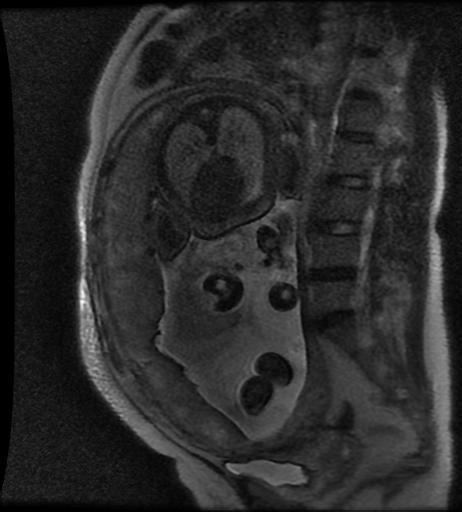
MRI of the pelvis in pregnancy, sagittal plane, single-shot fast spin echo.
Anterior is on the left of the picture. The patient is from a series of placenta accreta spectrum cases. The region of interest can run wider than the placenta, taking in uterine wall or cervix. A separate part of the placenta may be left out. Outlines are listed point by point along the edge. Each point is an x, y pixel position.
{"placental region of interest": "outline (129, 164) (143, 176) (162, 267) (163, 306) (154, 350) (172, 363) (208, 407) (247, 437) (279, 438) (303, 428) (354, 437) (350, 469) (322, 471) (285, 460) (222, 456) (201, 447) (161, 415) (123, 373) (104, 341) (92, 228) (101, 192) (112, 171)"}
From top to bottom the region covers roughly 60% of the picture.